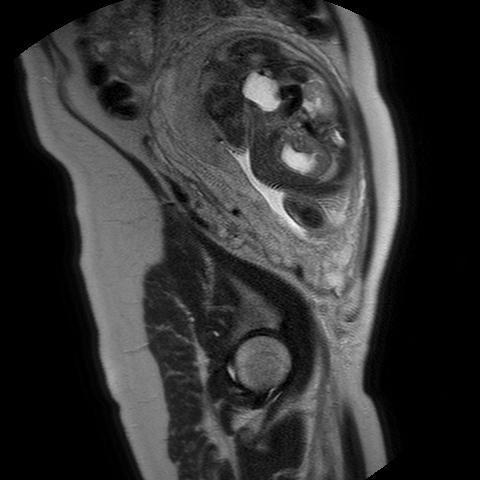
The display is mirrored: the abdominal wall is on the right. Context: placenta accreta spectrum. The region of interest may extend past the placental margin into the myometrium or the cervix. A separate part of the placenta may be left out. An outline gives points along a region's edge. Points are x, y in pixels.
Placental MRI, sagittal, single-shot TSE.
Placental region of interest: outline 240,16 190,31 177,42 166,55 149,112 178,174 200,184 219,213 237,217 247,194 245,181 196,111 195,103 196,82 208,53 229,37 254,27 248,18.
From top to bottom the region covers roughly 40% of the picture.